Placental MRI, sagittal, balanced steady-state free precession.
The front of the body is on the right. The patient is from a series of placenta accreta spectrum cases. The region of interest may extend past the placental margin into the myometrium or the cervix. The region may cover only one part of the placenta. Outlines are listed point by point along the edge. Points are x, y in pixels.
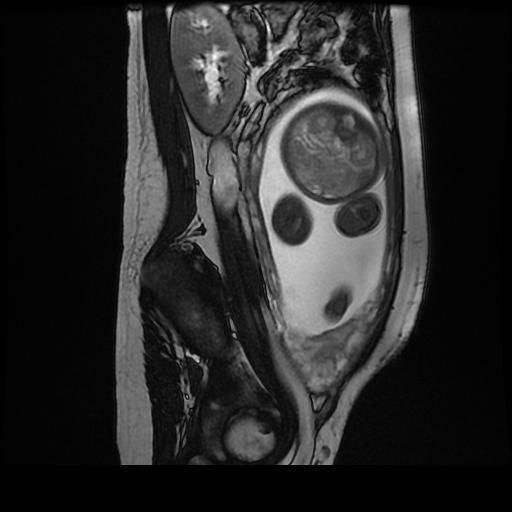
Region of interest for placenta accreta: outline 383,278 350,317 323,333 277,327 314,393 330,391 357,356 380,308.
- The region takes up about 2% of the picture's area.